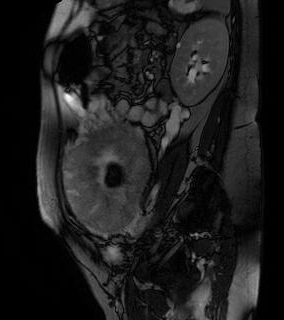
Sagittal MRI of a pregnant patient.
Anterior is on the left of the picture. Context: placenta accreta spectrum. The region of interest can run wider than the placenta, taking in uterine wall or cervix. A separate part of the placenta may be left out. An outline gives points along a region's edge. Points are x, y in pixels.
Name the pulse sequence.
Balanced SSFP.
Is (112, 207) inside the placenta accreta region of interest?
Yes.
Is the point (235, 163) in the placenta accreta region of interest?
No, it lies outside the region.
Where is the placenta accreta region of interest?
Placenta accreta region of interest: outline (130, 132) (139, 133) (144, 142) (149, 172) (129, 222) (104, 236) (86, 226) (70, 206) (64, 184) (66, 157) (70, 150) (81, 146) (103, 147) (95, 159) (96, 179) (104, 189) (117, 191) (127, 183) (126, 165) (117, 154) (117, 143).